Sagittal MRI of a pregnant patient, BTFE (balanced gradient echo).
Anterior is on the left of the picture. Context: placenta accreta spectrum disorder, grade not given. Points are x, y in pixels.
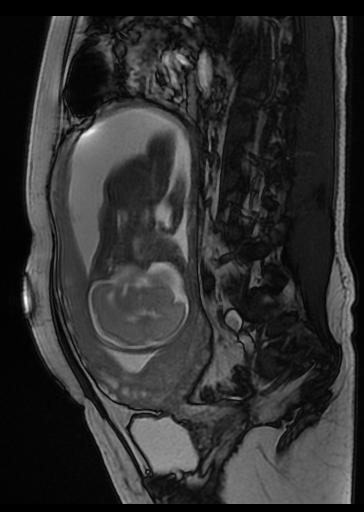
Position of the amniotic fluid: (93, 143) and (88, 199).
Position of the fetal trunk: (138, 185).
Position of the paraspinal muscle: (306, 238).
Position of the maternal vertebral body: (247, 249).
Position of the placenta: (179, 353).